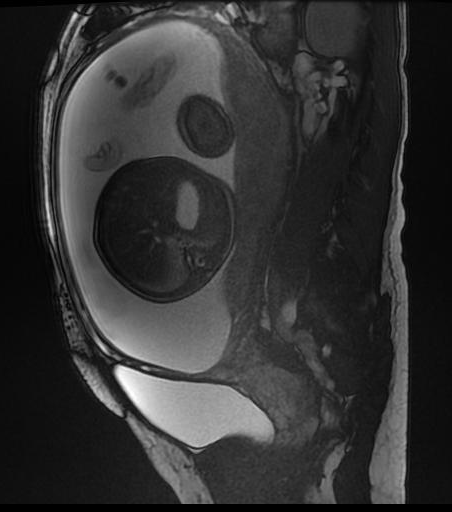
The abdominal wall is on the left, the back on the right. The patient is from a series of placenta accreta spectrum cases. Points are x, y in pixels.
Sagittal MRI of a pregnant patient, balanced SSFP.
Placenta: (246, 80) and (263, 220).
Fetal limb: (207, 131).
Paraspinal muscle: (358, 146), (360, 217) and (355, 270).
Fetal trunk: (120, 219).